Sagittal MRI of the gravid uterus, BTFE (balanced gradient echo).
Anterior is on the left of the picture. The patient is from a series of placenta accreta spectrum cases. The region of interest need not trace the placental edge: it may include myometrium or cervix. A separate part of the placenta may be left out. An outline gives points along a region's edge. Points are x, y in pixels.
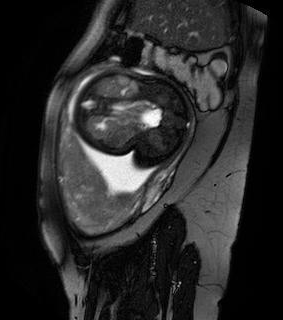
The placental region of interest is at most about 40% as thick as it is long.
Placental region of interest: outline 67,135 74,136 87,163 100,173 109,198 139,189 141,200 134,218 107,233 83,237 69,219 58,187 56,153 60,139.